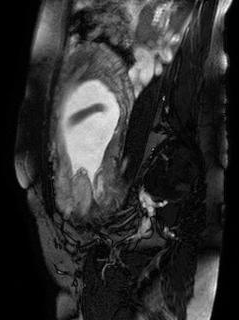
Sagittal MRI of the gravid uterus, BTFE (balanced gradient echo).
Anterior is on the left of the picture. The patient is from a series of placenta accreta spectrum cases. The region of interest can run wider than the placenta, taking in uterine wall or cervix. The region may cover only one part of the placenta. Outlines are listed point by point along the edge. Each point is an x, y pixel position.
The region of interest for placenta accreta fills about 5% of the picture. From top to bottom the region covers roughly 30% of the picture.
Position of the region of interest for placenta accreta: outline (53, 120) (61, 131) (73, 180) (84, 173) (90, 184) (95, 188) (97, 172) (102, 164) (105, 152) (117, 132) (123, 127) (122, 147) (117, 157) (120, 195) (112, 196) (111, 206) (101, 208) (93, 200) (83, 213) (72, 209) (70, 215) (66, 215) (55, 204) (58, 196) (50, 156) (51, 141) (49, 132).